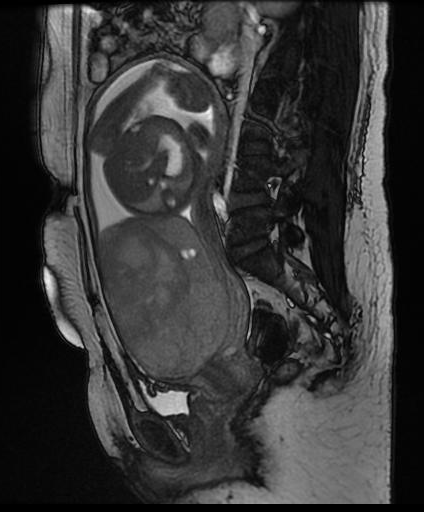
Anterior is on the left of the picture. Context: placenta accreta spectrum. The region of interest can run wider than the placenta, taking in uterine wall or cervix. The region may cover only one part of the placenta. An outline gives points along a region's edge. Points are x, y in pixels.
Sagittal MRI of the gravid uterus, balanced SSFP.
At its thickest the region of interest for placenta accreta measures about 60% of its long extent.
Region of interest for placenta accreta: outline (157, 215) (186, 218) (196, 228) (214, 220) (249, 304) (245, 336) (261, 372) (248, 390) (210, 397) (147, 377) (132, 365) (104, 299) (97, 244) (116, 223).